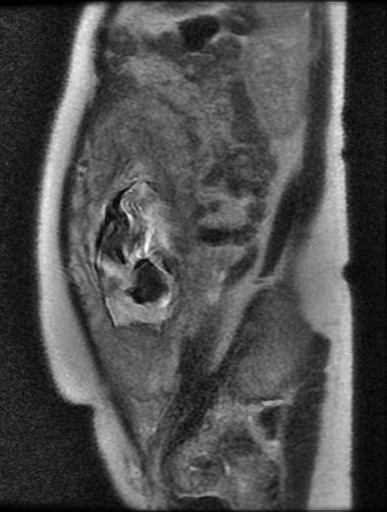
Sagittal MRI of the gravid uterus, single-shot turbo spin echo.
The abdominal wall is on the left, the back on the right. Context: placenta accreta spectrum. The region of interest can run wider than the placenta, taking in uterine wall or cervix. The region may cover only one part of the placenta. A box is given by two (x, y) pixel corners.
Position of the placental region of interest: box (93, 322)-(177, 400).
From top to bottom the region covers roughly 15% of the picture.